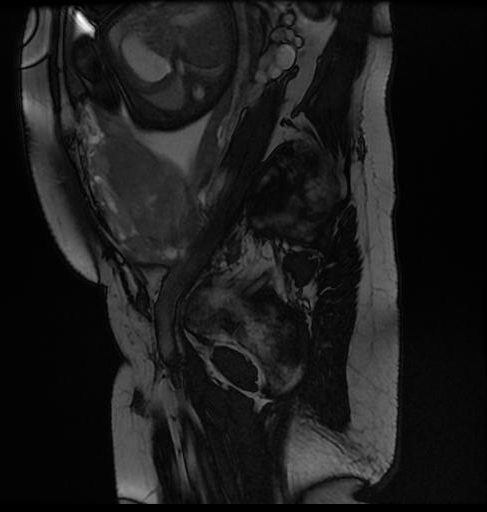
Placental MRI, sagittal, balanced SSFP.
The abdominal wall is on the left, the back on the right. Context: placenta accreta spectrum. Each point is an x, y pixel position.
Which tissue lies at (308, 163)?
Hip bone.
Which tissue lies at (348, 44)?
Paraspinal muscle.
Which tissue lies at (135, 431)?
Subcutaneous fat.
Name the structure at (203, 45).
Fetal brain.
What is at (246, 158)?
Iliopsoas muscle.